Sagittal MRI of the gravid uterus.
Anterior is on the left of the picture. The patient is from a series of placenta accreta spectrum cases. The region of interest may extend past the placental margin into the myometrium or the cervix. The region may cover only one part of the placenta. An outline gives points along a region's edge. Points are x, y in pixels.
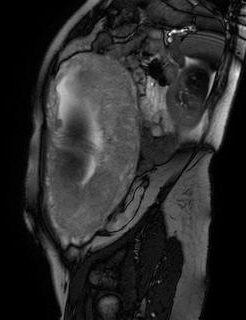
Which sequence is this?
Balanced turbo field echo.
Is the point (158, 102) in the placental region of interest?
No, it lies outside the region.
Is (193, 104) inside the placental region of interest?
No, it lies outside the region.
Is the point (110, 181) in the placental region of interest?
Yes, it lies within the region.
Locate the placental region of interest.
Placental region of interest: outline (87, 51) (120, 62) (133, 81) (138, 124) (135, 177) (94, 234) (80, 246) (70, 242) (65, 247) (45, 209) (43, 149) (47, 140) (53, 150) (51, 165) (63, 188) (81, 189) (88, 184) (105, 144) (100, 111) (94, 101) (72, 91) (67, 82) (70, 74) (62, 65) (73, 54).